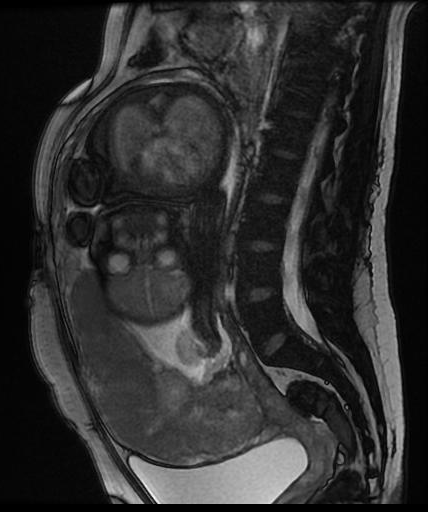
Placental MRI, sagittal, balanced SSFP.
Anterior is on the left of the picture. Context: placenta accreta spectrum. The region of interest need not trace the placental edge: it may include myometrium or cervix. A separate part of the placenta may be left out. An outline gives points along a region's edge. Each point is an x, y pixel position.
The placenta accreta region of interest spans about 40% of the picture's height. It fills about 10% of the picture.
Position of the placenta accreta region of interest: outline 82,270 96,271 104,316 140,345 147,360 162,359 199,390 231,367 238,331 265,384 319,433 318,450 307,458 293,434 199,465 126,449 84,385 67,326.